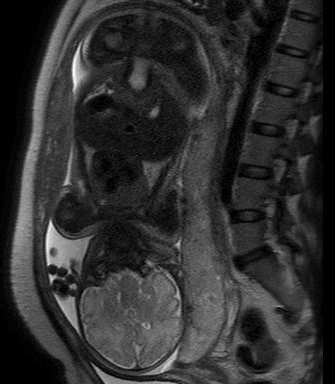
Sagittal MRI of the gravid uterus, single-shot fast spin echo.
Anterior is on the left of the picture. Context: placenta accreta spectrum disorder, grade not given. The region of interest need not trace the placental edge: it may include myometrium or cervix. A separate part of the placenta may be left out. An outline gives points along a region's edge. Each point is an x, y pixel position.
Measurements: The placenta accreta region of interest is at most about 20% as thick as it is long.
Placenta accreta region of interest: outline 219,94 225,117 214,191 224,250 240,288 223,350 244,377 225,382 174,380 167,376 190,321 183,243 191,207 186,163 206,110.